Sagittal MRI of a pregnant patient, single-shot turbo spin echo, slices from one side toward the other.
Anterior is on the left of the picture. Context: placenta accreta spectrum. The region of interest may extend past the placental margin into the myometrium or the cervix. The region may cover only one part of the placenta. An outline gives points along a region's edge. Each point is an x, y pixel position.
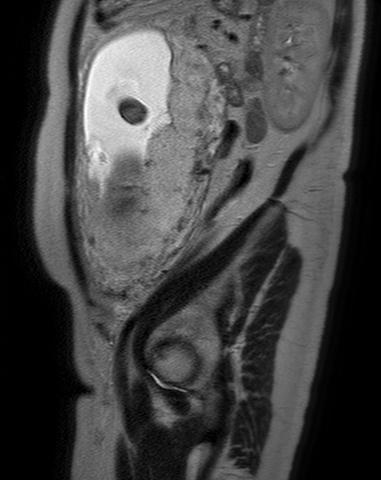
Image 1: placental region of interest, outline 173,32 206,51 222,86 225,119 176,261 157,284 124,295 96,284 84,258 77,185 93,176 111,221 131,223 145,212 149,143 172,117 167,103 177,82 169,44.
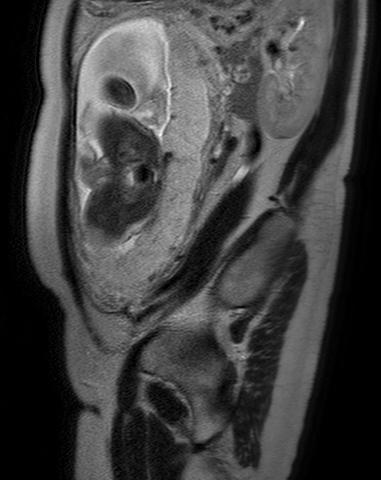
Image 2: region of interest, outline 172,16 201,31 219,50 223,94 214,156 198,223 175,268 137,309 113,310 93,305 78,249 128,253 160,219 169,179 162,134 171,116 167,26.
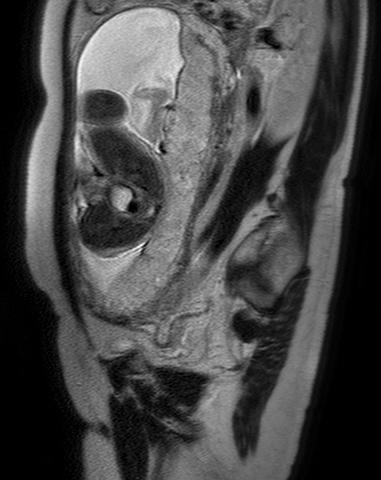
Image 3: region of interest, outline 186,10 214,25 236,69 220,168 200,204 186,264 171,294 129,324 113,325 101,318 102,304 137,266 170,214 173,177 162,149 185,70.
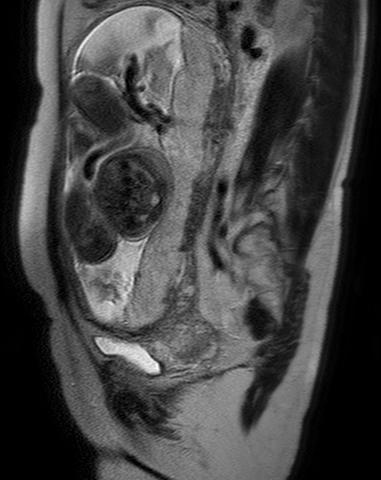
Image 4: region of interest, outline 190,16 228,50 231,84 194,248 195,300 214,336 214,355 197,364 172,365 153,359 126,334 126,320 142,254 174,200 178,174 163,136.
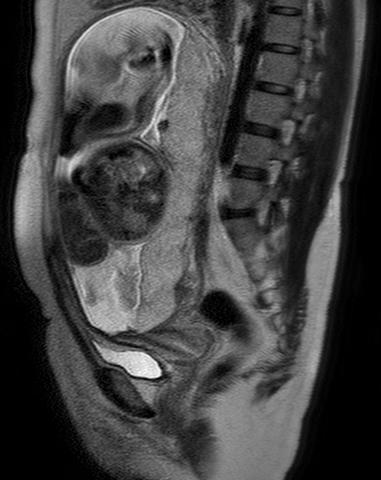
Image 5: region of interest, outline 194,21 221,47 229,83 205,205 198,302 184,318 219,335 210,356 185,365 135,347 132,338 142,310 144,251 175,202 163,127.
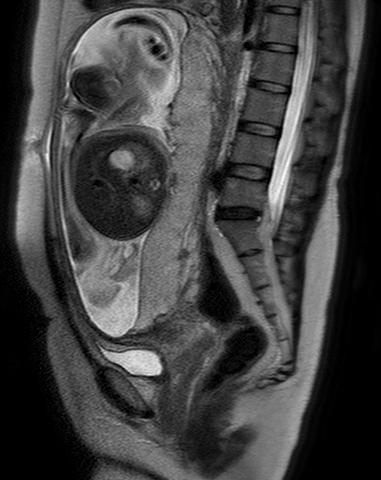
Image 6: region of interest, outline 187,11 208,28 221,57 226,96 219,141 206,177 202,272 196,306 196,311 215,325 214,341 196,356 169,354 150,344 127,341 139,316 145,244 170,197 172,151 176,145 170,125 180,90 181,60 189,28.
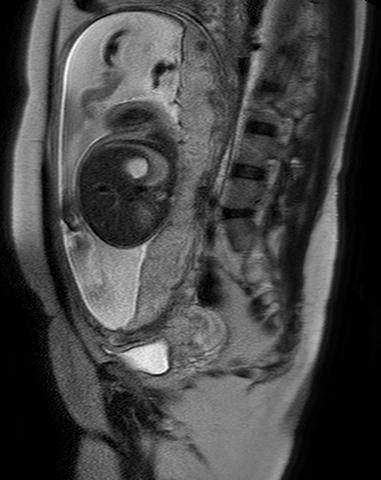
Image 7: region of interest, outline 191,18 208,33 221,60 226,102 221,152 206,187 191,270 194,302 211,310 226,329 213,348 192,354 159,331 127,328 137,318 149,243 171,220.
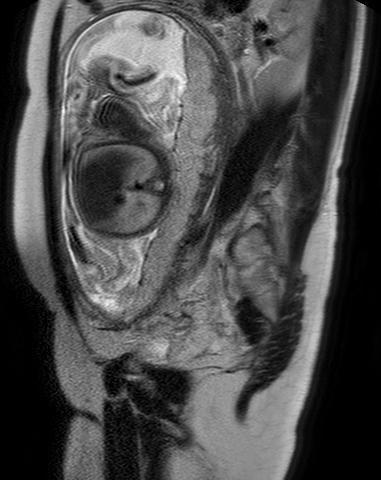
Image 8: region of interest, outline 190,19 198,20 216,40 233,81 231,135 204,212 183,247 158,306 144,319 123,325 139,293 148,250 178,191 172,144 181,128 190,84.
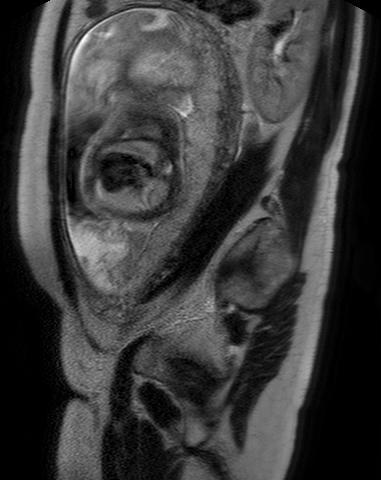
Image 9: region of interest, outline 196,22 207,23 224,41 234,67 240,96 235,154 175,264 135,301 121,299 160,220 187,195 187,119 196,108 200,78.
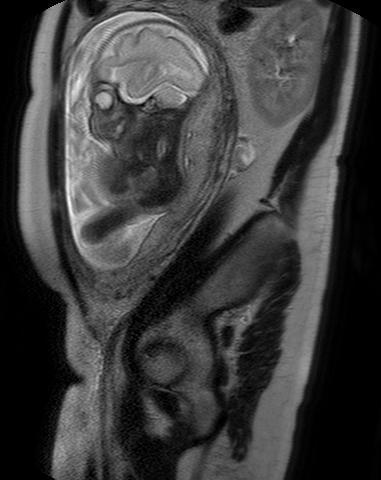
Image 10: region of interest, outline 216,48 230,78 236,122 212,202 177,254 154,279 131,293 113,295 108,286 130,272 148,231 180,204 186,191 192,131 213,87.